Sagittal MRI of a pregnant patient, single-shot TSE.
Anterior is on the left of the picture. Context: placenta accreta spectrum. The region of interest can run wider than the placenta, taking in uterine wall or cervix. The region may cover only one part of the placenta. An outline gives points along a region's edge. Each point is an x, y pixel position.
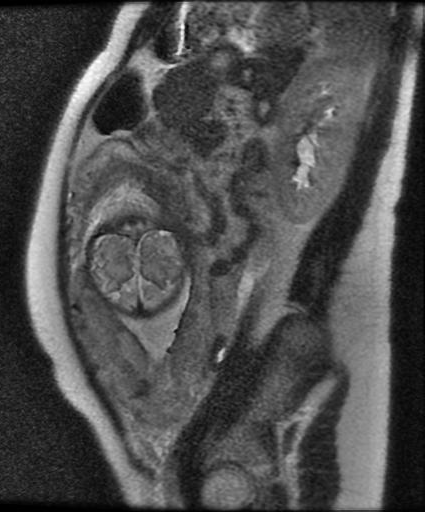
Position of the region of interest for placenta accreta: outline 76,262 105,307 152,357 173,341 193,285 209,279 210,369 194,407 175,429 136,420 97,378 70,304.
Measurements: From top to bottom the region covers roughly 35% of the picture. It fills about 6% of the picture.